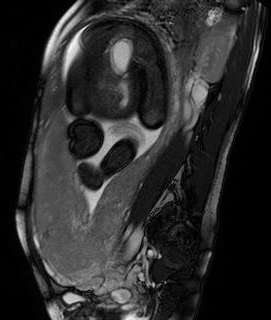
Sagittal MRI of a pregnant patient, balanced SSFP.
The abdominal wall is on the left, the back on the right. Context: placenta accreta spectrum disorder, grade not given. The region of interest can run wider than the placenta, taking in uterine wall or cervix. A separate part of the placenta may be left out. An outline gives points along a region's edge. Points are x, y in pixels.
- The placenta accreta region of interest takes up about 13% of the picture's area.
- From top to bottom the region covers roughly 60% of the picture.
Position of the placenta accreta region of interest: outline 63,108 71,164 91,219 111,181 152,150 150,167 129,205 113,254 121,267 122,285 104,293 60,287 44,269 33,238 37,148.